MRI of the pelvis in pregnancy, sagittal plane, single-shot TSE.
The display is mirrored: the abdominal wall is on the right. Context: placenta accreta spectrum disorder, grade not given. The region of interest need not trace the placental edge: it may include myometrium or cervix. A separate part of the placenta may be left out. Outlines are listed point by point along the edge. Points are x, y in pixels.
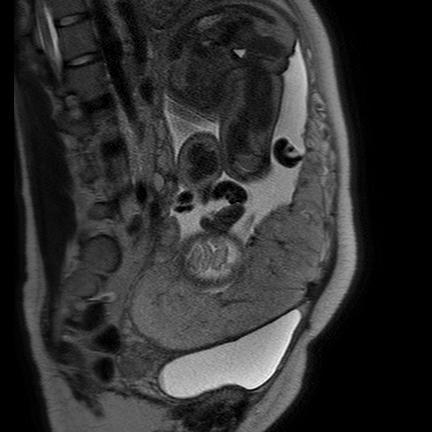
Measurements: The placental region of interest fills about 10% of the picture. From top to bottom the region covers roughly 45% of the picture.
Placental region of interest: outline 310,156 290,204 263,222 226,291 199,296 180,284 173,265 177,220 164,216 126,302 133,332 163,351 218,344 255,330 314,292 329,256 332,207 325,175.